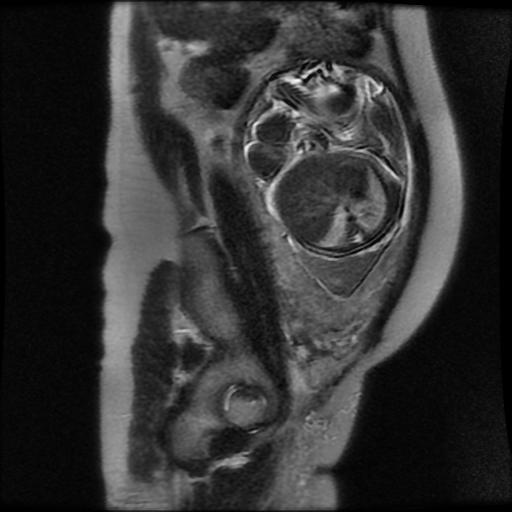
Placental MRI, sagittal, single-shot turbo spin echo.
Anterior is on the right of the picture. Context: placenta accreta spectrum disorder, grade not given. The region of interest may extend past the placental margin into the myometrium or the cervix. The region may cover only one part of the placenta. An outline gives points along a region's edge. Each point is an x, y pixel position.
Position of the placental region of interest: outline 244,180 246,195 261,222 270,271 292,339 304,349 338,352 357,338 369,320 400,250 401,222 379,266 349,293 339,296 303,263 263,206 257,190.
The region fills about 3% of the picture.